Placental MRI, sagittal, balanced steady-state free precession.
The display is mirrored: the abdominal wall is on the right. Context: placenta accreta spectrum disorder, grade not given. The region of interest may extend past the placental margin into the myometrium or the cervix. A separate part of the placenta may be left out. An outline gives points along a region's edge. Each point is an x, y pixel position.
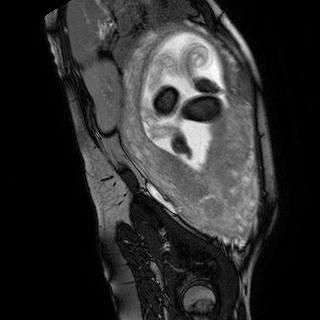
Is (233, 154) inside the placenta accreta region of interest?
Yes, it lies within the region.
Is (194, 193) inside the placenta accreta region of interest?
Yes, it is inside.
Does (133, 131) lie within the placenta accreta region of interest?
No.
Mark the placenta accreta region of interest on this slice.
Placenta accreta region of interest: outline (239, 101) (220, 115) (202, 168) (193, 169) (151, 147) (153, 176) (180, 217) (213, 235) (233, 240) (242, 239) (250, 229) (258, 197) (255, 139).